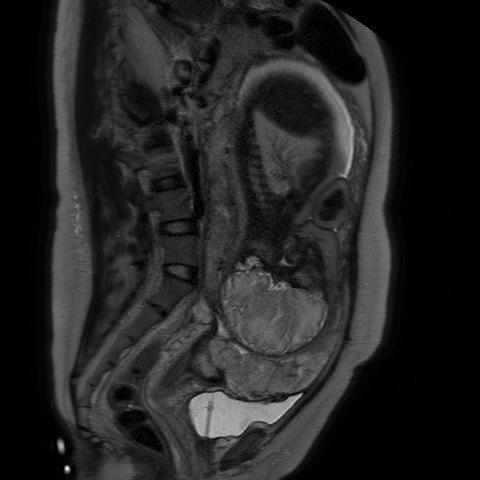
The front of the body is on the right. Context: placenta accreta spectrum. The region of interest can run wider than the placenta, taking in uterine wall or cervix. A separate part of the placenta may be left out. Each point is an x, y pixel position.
MRI of the pelvis in pregnancy, sagittal plane, single-shot fast spin echo.
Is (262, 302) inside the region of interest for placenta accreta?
No.
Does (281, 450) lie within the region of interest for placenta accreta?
No, it lies outside the region.